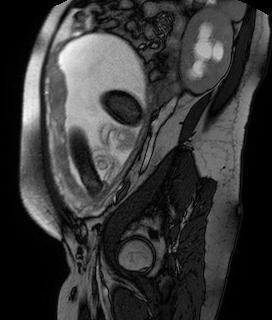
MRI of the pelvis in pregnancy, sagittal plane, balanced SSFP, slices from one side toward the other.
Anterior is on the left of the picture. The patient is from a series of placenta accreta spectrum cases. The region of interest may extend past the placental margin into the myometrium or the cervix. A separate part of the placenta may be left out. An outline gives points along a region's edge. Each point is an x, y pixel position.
Image 1: placental region of interest, outline 62,41 65,42 58,51 56,65 65,83 63,130 66,164 73,180 89,196 86,208 77,213 72,211 56,185 49,168 46,138 44,68 52,45.
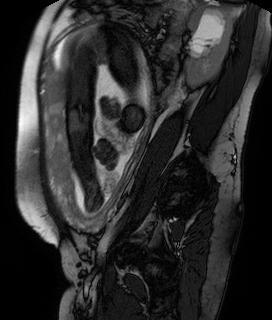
Image 2: region of interest, outline 54,42 50,58 53,68 61,70 64,84 64,144 73,195 80,213 88,218 100,213 103,219 91,231 75,226 53,199 44,161 38,81 42,62.
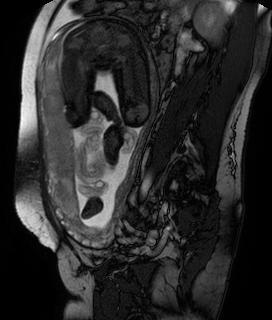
Image 3: region of interest, outline 68,23 77,23 61,39 57,77 63,93 64,118 72,135 75,198 78,216 85,225 94,229 110,225 112,238 105,247 89,247 75,240 59,224 47,195 41,150 37,78 39,64 53,36.
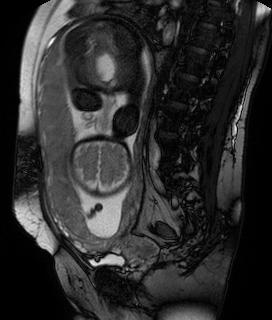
Image 4: region of interest, outline 58,31 61,31 57,49 63,99 71,121 66,177 86,228 94,236 105,240 112,237 120,226 123,204 132,187 139,160 143,192 130,232 148,236 155,241 157,256 148,265 136,266 122,255 110,252 86,254 60,232 49,211 37,122 37,82 45,49 51,37.
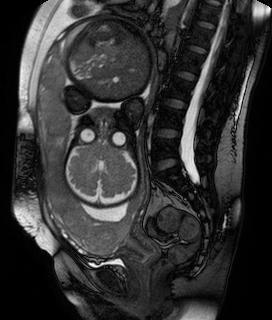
Image 5: region of interest, outline 56,41 63,75 58,93 69,124 61,157 64,181 84,212 104,223 122,220 146,184 148,194 141,221 159,247 157,256 144,265 129,263 120,256 82,254 63,239 48,217 39,152 37,91 46,56.
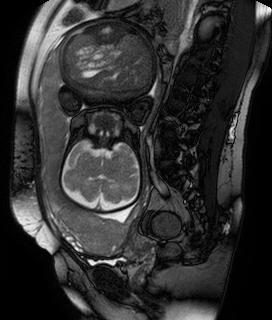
Image 6: region of interest, outline 55,49 59,73 56,102 68,125 57,171 57,188 68,203 86,214 103,220 117,220 122,224 140,204 139,231 155,243 154,254 150,259 134,262 121,255 94,255 70,250 58,237 47,217 38,151 37,99 44,59.
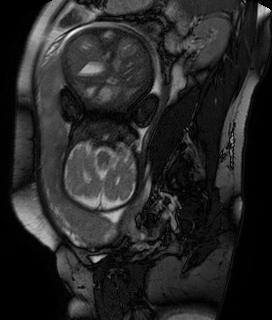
Image 7: region of interest, outline 61,35 56,100 65,140 60,158 59,185 73,205 106,219 111,224 120,224 121,228 116,244 96,251 76,247 57,229 43,192 38,135 37,66 48,47.
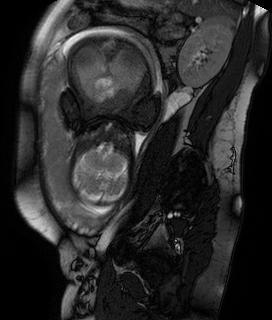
Image 8: region of interest, outline 53,44 61,44 61,59 65,64 63,79 55,96 56,114 68,138 64,164 65,189 91,215 104,214 113,208 100,231 94,236 73,231 54,212 44,185 37,112 38,73 46,52.
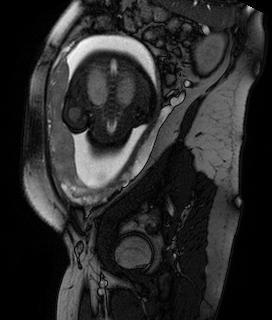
Image 9: region of interest, outline 58,51 62,51 67,71 60,122 70,132 74,168 84,185 105,189 96,202 83,205 67,195 53,171 47,130 47,88 52,60.